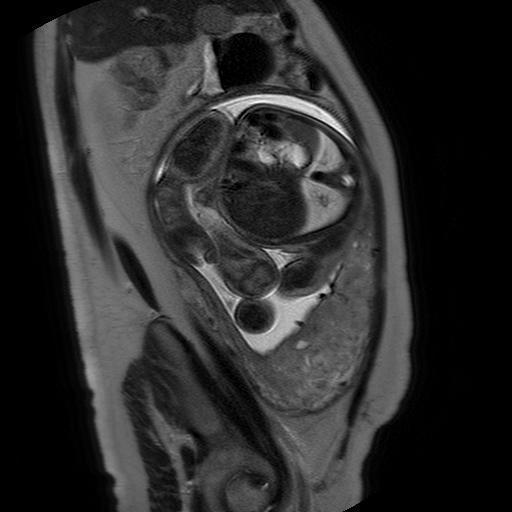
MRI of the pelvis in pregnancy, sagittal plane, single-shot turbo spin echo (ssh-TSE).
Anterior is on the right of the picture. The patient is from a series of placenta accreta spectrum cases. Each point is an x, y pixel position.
Position of the fetal limb: (189, 154).
Position of the fetal trunk: (268, 215).
Position of the placenta: (332, 332).
Position of the iliopsoas muscle: (242, 417).